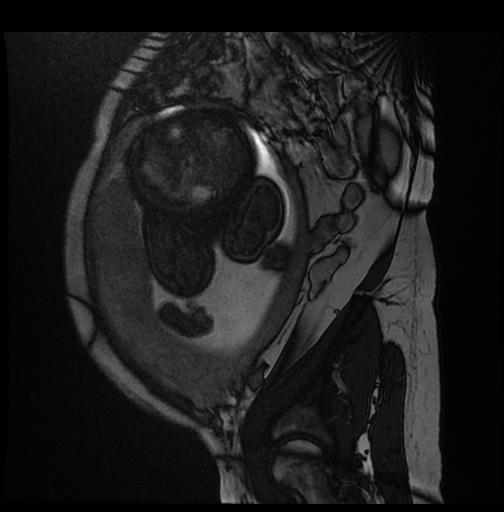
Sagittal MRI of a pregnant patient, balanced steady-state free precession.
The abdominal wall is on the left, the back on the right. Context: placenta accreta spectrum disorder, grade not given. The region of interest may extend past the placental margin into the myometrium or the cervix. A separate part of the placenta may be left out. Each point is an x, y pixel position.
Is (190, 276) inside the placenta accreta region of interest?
No, it lies outside the region.
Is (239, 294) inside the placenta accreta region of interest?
No, it is outside.
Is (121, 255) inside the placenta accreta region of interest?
Yes.